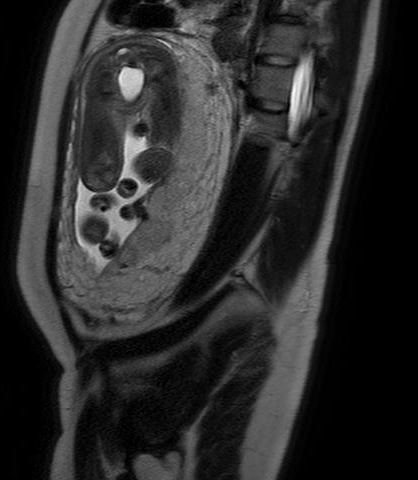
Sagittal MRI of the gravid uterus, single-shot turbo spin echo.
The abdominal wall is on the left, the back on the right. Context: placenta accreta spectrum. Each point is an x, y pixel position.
{"fetal trunk": "(130, 80)", "iliopsoas muscle": "(269, 127)", "placenta": "(150, 237)", "hip or thigh muscle": "(129, 384), (97, 421) and (151, 422)"}